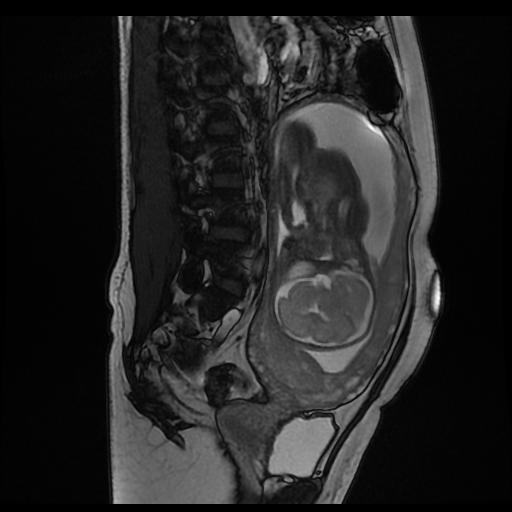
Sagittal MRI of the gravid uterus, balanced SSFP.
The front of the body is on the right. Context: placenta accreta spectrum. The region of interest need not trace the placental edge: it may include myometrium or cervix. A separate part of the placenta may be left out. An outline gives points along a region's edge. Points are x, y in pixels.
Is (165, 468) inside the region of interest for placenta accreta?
No, it is outside.
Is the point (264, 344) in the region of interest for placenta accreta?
Yes, it lies within the region.
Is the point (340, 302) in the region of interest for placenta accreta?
No.
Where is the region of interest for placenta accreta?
Region of interest for placenta accreta: outline 399,158 395,167 398,208 378,272 380,303 375,329 346,369 326,373 291,347 271,325 262,306 263,293 246,344 253,367 278,405 301,411 347,402 370,384 392,346 408,289 407,230 415,205 415,185.